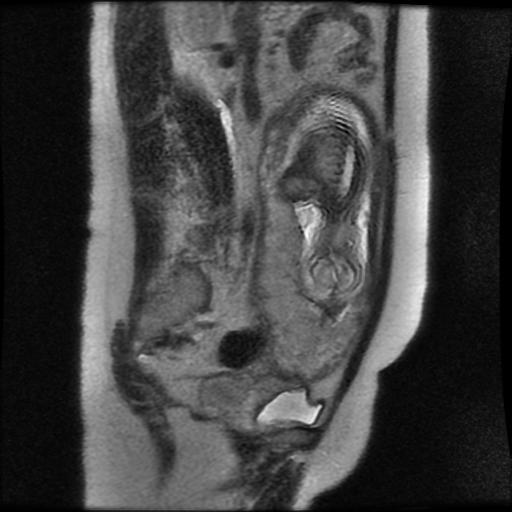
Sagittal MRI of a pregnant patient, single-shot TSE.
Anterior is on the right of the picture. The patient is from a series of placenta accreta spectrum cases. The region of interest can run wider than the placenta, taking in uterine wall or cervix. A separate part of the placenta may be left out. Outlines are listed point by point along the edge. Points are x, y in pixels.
Position of the placenta accreta region of interest: outline 267,190 262,191 255,305 276,373 303,381 325,374 351,347 368,313 368,290 336,324 328,326 315,319 296,291 300,236 292,207.
From top to bottom the region covers roughly 35% of the picture. It takes up about 4% of the picture's area.